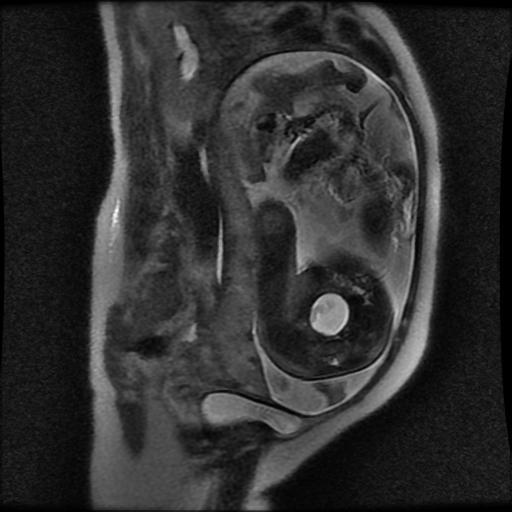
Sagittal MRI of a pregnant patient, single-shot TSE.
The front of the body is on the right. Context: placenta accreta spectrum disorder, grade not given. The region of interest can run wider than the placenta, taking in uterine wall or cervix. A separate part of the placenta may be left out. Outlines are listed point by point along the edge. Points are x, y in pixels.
- At its thickest the placental region of interest measures about 25% of its long extent.
Position of the placental region of interest: outline 219,123 209,155 226,206 226,261 209,324 189,340 176,360 172,385 178,396 229,392 269,403 252,334 258,296 256,227 235,179.